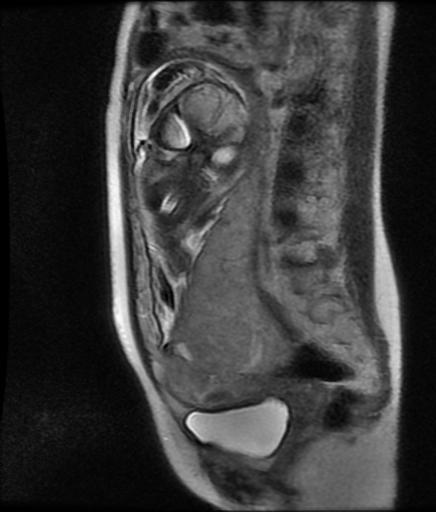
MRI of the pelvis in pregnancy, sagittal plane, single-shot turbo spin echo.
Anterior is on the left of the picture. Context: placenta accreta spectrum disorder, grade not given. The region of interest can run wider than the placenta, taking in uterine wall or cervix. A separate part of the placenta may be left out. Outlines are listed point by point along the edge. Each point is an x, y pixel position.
Measurements: From top to bottom the placenta accreta region of interest covers roughly 45% of the picture.
Placenta accreta region of interest: outline 253,173 262,177 260,286 289,335 289,359 277,384 258,401 191,407 162,380 168,346 197,260.